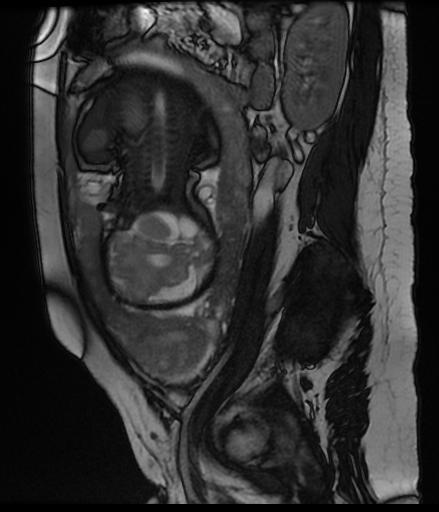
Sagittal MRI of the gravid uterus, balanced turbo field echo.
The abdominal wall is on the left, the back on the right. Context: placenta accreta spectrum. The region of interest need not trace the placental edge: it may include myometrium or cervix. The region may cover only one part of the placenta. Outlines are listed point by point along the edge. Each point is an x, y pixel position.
Placental region of interest: outline 187,63 215,78 239,109 249,142 253,224 222,347 192,384 172,387 162,386 145,373 115,336 76,263 70,226 75,201 92,207 98,215 100,270 106,290 124,313 196,320 220,255 218,196 225,148 220,119 186,74.
The region takes up about 7% of the picture's area. From top to bottom the region covers roughly 65% of the picture.